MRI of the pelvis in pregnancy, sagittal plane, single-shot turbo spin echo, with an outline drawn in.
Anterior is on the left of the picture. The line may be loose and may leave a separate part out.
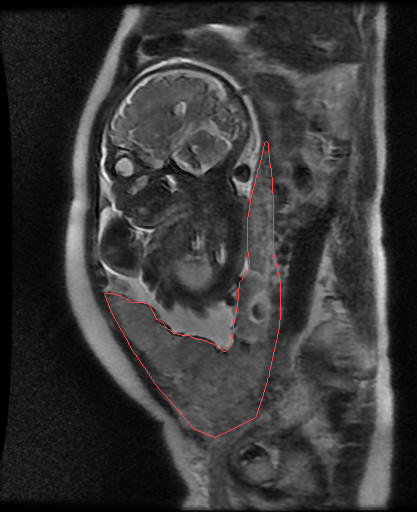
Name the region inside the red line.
The placenta accreta region of interest. It fills about 7% of the picture. It spans about 55% of the picture's height.